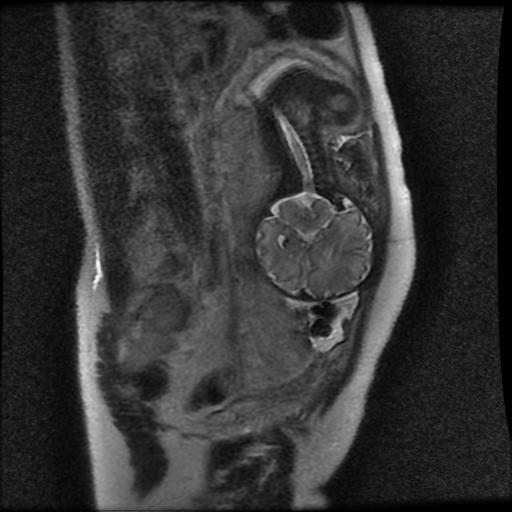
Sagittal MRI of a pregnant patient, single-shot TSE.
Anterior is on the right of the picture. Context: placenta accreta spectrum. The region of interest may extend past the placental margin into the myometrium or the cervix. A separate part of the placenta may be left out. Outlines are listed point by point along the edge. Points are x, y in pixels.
Placenta accreta region of interest: outline 244,109 219,112 200,131 203,187 233,285 233,362 246,403 267,424 288,419 337,370 347,339 319,352 246,257 250,219 277,171.
- The region takes up about 7% of the picture's area.
- From top to bottom the region covers roughly 60% of the picture.